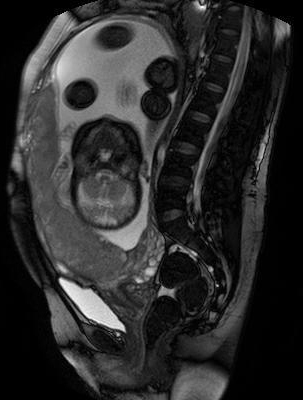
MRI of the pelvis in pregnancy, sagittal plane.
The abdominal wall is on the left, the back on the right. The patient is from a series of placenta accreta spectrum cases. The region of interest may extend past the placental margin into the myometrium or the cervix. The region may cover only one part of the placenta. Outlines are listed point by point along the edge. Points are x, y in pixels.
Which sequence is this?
Balanced SSFP.
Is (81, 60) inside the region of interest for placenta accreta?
No, it is outside.
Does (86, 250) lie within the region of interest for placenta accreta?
Yes, it lies within the region.
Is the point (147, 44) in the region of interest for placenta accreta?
No, it lies outside the region.
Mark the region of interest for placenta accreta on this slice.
Region of interest for placenta accreta: outline 46,69 52,80 57,129 58,152 51,167 52,185 62,206 124,251 131,252 140,243 150,217 162,236 162,256 150,283 153,295 140,317 124,315 114,309 97,288 65,277 53,266 40,244 33,220 25,136 31,90.